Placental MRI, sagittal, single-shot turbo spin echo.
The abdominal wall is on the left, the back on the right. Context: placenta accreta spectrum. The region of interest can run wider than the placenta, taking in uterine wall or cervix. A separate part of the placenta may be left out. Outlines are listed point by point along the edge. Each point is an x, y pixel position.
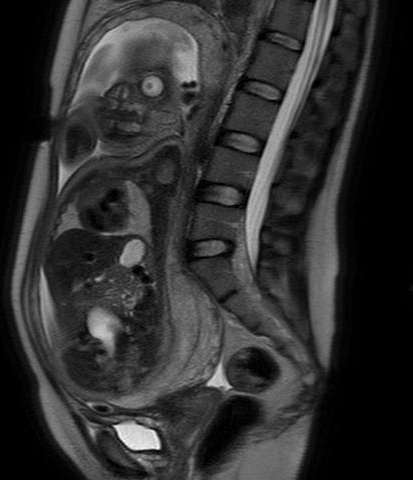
Region of interest for placenta accreta: outline 172,1 210,14 229,57 182,238 185,264 210,296 222,327 209,375 188,390 217,395 204,418 182,432 150,417 98,411 87,402 133,394 168,361 173,340 168,234 187,169 187,125 201,98 203,70 198,42 176,20 121,22 80,62 82,45 114,9.
- The region spans about 90% of the picture's height.